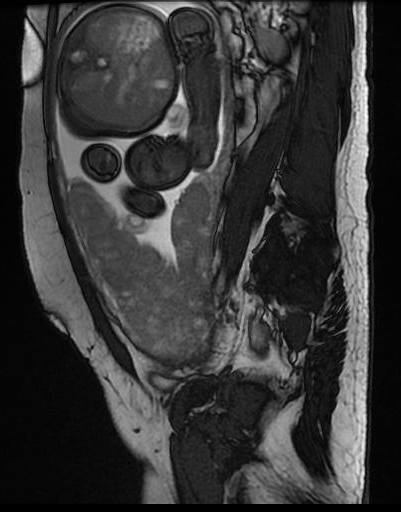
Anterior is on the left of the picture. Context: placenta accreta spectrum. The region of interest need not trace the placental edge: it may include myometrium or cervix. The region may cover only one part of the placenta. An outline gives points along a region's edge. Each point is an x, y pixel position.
Placental MRI, sagittal, two sequences at about the same level.
Image 1, balanced SSFP: placenta accreta region of interest, outline 202,173 218,192 211,349 195,363 170,365 131,343 101,305 68,222 66,199 74,180 90,187 114,209 120,232 153,249 174,278 180,271 172,214.
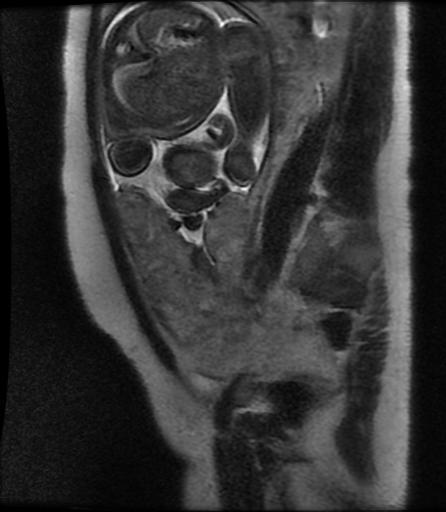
Image 2, single-shot turbo spin echo: region of interest, outline 124,189 156,202 208,264 212,206 239,192 247,198 241,279 253,306 253,329 235,371 221,376 175,358 124,244 116,207.